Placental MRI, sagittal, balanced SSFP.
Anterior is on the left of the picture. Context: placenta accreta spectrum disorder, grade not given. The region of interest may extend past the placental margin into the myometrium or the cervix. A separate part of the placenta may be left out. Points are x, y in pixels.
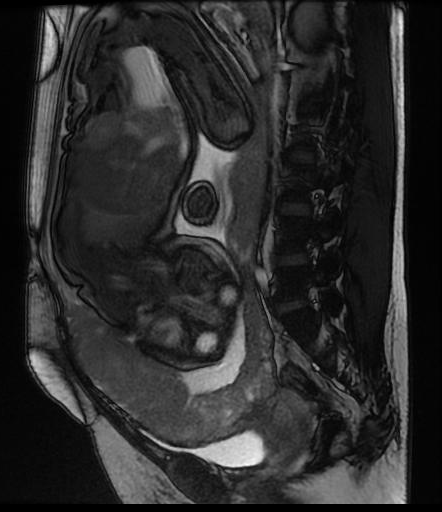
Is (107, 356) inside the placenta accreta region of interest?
Yes, it lies within the region.
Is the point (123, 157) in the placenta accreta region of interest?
No, it is outside.